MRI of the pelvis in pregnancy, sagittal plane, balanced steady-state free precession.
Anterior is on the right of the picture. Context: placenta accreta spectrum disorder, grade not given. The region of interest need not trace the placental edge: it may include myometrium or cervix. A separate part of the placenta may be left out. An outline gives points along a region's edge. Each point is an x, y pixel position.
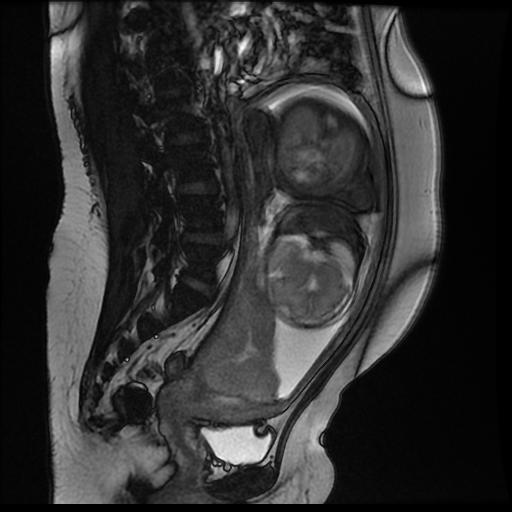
The placenta accreta region of interest fills about 3% of the picture. At its thickest the region measures about 40% of its long extent.
Placenta accreta region of interest: outline 251,241 240,277 212,334 191,360 198,389 217,422 244,424 276,415 276,381 269,358 273,314 254,285 256,244.